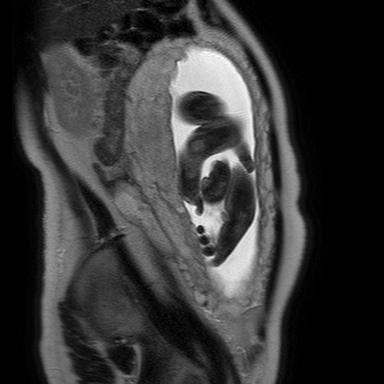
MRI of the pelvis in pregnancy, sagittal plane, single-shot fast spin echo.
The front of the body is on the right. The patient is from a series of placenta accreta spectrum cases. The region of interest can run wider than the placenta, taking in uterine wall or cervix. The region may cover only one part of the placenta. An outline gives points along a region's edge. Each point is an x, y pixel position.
At its thickest the region of interest for placenta accreta measures about 20% of its long extent. It fills about 6% of the picture.
{"region of interest for placenta accreta": "outline 165,39 144,57 132,76 124,111 123,147 181,262 198,289 206,290 211,289 206,266 179,199 173,174 170,97 166,83 184,48 183,42"}